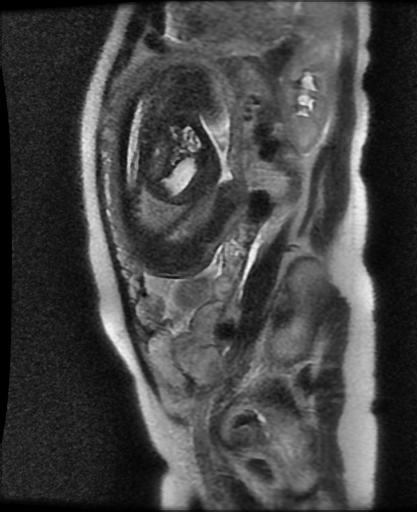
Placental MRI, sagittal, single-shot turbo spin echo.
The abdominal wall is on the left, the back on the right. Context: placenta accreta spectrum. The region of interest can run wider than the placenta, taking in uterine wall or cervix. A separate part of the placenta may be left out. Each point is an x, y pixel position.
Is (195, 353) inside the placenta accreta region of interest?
Yes.
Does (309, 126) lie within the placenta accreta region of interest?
No.
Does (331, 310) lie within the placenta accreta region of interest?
No, it lies outside the region.